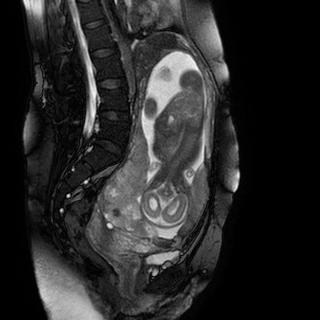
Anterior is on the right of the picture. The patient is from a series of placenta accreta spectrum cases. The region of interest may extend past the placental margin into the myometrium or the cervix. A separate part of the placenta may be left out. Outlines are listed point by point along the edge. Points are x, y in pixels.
Sagittal MRI of a pregnant patient, balanced turbo field echo.
Placental region of interest: outline 134,124 127,152 98,192 87,226 95,249 116,260 184,246 209,197 207,159 192,187 186,221 171,241 159,239 155,227 141,218 135,200 145,184 146,141.
- From top to bottom the region covers roughly 40% of the picture.
- It takes up about 7% of the picture's area.